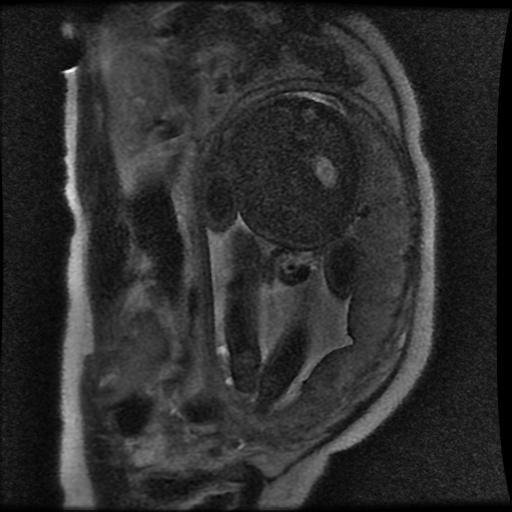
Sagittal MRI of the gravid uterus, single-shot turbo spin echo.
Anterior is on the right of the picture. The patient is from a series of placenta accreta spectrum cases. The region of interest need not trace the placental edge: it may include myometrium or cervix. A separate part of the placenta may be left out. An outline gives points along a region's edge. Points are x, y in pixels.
The placenta accreta region of interest spans about 55% of the picture's height. It is at most about 20% as thick as it is long.
Position of the placenta accreta region of interest: outline (398, 158) (366, 196) (358, 215) (364, 258) (352, 306) (357, 336) (322, 358) (308, 376) (304, 396) (286, 411) (232, 426) (251, 433) (289, 433) (328, 417) (367, 381) (393, 348) (408, 311) (413, 254) (413, 205).